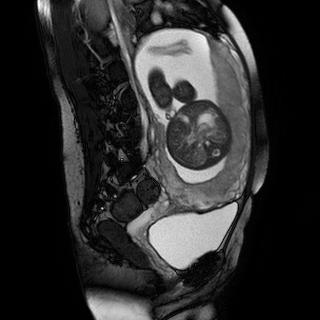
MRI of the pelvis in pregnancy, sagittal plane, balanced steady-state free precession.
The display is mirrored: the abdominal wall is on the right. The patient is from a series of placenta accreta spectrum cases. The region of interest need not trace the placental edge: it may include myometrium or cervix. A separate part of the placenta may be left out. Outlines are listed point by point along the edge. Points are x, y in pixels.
The placenta accreta region of interest fills about 7% of the picture.
Placenta accreta region of interest: outline 219,43 212,44 212,50 218,99 232,126 228,162 212,180 189,185 179,178 165,155 161,126 151,121 145,164 161,185 156,203 159,214 208,211 239,197 246,182 251,140 249,89 241,58 231,45.